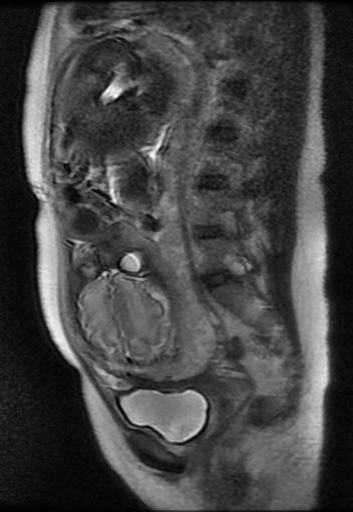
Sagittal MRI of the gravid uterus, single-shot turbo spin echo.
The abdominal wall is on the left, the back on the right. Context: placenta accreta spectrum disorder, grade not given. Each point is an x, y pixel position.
Fetal trunk: (127, 124).
Placenta: (176, 257).
Fetal brain: (120, 316).
Gluteal muscle: (267, 450).